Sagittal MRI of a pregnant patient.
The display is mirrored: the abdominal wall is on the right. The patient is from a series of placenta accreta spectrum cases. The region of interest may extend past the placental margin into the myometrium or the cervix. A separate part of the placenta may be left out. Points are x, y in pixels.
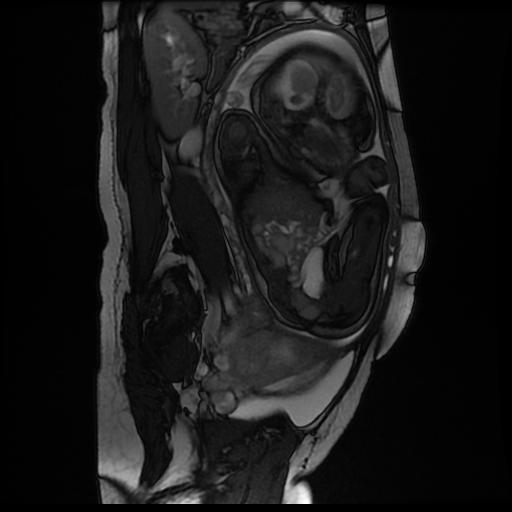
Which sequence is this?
Balanced SSFP.
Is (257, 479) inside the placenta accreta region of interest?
No.
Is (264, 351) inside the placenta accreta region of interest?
Yes.